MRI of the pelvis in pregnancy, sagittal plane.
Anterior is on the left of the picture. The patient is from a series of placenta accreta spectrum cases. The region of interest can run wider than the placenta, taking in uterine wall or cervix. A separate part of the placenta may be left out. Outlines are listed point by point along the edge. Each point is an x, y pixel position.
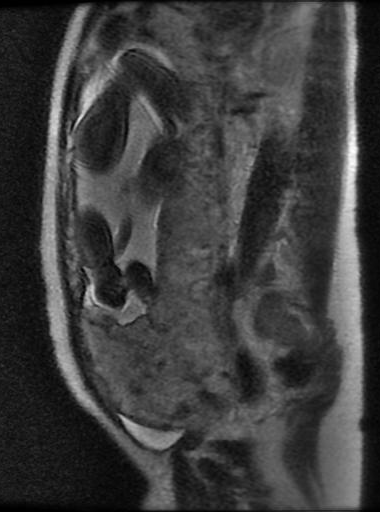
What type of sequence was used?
Single-shot fast spin echo.
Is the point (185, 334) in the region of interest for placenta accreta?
Yes.
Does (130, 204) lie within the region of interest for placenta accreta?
No.
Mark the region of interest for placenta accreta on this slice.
Region of interest for placenta accreta: outline 213,94 227,185 227,320 237,383 230,401 205,418 165,427 109,408 80,317 134,320 149,309 158,291 168,189 194,148.